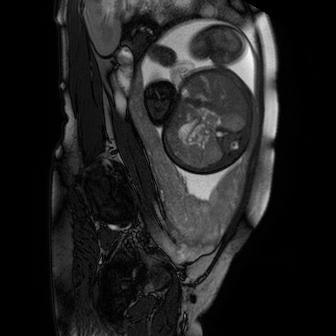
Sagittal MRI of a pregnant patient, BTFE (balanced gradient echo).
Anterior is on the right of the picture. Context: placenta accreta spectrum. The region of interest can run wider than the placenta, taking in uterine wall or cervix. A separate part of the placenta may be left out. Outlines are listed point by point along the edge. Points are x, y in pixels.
The region of interest for placenta accreta takes up about 5% of the picture's area. From top to bottom the region covers roughly 55% of the picture.
Position of the region of interest for placenta accreta: outline (138, 69) (127, 106) (148, 156) (167, 225) (180, 245) (216, 244) (234, 212) (245, 183) (246, 154) (237, 167) (223, 177) (208, 201) (188, 195) (177, 172) (166, 160) (145, 113).